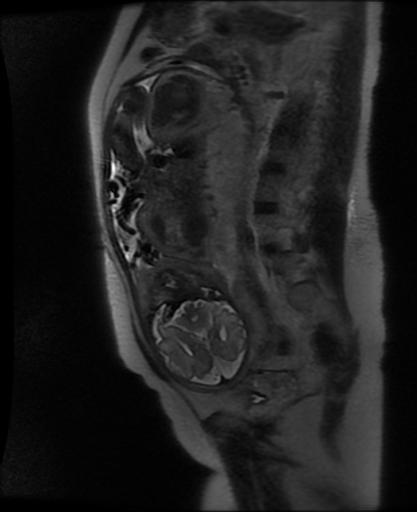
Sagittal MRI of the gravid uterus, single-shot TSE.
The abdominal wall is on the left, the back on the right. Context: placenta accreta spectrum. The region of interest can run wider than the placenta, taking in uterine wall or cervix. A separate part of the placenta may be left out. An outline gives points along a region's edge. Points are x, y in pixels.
Measurements: From top to bottom the placenta accreta region of interest covers roughly 55% of the picture. It fills about 4% of the picture.
Position of the placenta accreta region of interest: outline (211, 81) (220, 81) (242, 111) (241, 243) (267, 320) (254, 359) (235, 298) (214, 262) (207, 186) (207, 131) (217, 116) (208, 93) (207, 82).